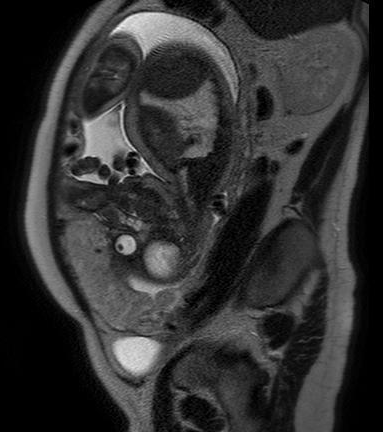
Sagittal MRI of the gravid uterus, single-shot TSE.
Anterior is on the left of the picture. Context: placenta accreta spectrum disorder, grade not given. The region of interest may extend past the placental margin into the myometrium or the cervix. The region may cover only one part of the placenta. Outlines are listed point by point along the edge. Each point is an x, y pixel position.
The placental region of interest fills about 4% of the picture.
Position of the placental region of interest: outline (58, 199) (96, 219) (108, 243) (109, 265) (132, 291) (148, 296) (155, 305) (163, 288) (176, 288) (171, 315) (159, 332) (131, 332) (111, 325) (80, 297) (68, 273) (57, 233).